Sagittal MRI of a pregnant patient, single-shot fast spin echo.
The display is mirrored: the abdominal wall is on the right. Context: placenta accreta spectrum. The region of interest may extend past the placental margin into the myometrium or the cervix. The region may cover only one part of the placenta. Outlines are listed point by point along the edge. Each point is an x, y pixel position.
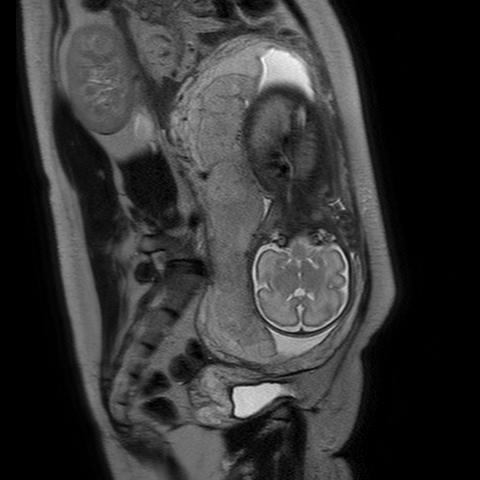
Measurements: At its thickest the placental region of interest measures about 20% of its long extent.
Position of the placental region of interest: outline 246,34 204,55 177,96 168,134 207,235 208,286 196,326 225,363 274,376 285,372 268,329 248,304 242,271 261,214 261,198 240,155 241,124 260,73.